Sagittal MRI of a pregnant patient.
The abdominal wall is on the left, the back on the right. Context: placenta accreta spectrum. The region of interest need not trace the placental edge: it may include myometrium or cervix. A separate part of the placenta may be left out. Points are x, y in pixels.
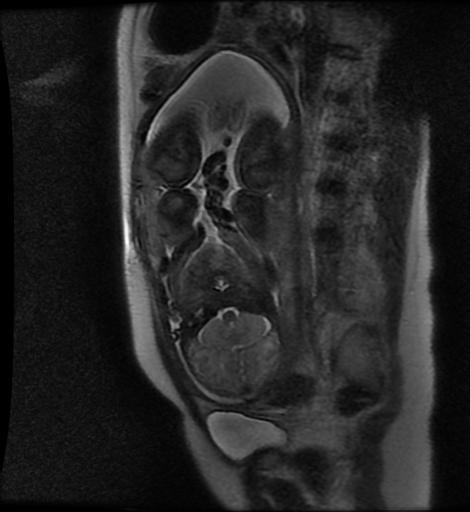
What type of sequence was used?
Single-shot TSE.
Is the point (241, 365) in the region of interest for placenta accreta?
No, it is outside.
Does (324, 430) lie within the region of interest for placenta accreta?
No, it is outside.
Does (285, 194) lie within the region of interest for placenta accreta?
Yes, it is inside.